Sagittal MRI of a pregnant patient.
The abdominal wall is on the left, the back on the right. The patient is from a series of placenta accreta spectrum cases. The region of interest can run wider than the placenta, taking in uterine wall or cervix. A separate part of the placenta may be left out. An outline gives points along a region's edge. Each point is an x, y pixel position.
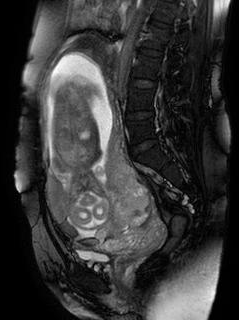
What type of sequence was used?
Balanced steady-state free precession.
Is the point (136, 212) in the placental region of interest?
Yes, it lies within the region.
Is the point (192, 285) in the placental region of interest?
No, it lies outside the region.
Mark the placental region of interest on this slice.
Placental region of interest: outline 120,126 130,160 155,194 165,236 160,246 137,254 115,255 74,248 56,231 48,210 45,198 46,172 51,170 69,196 66,220 77,231 77,238 93,238 111,219 112,204 106,161 113,132.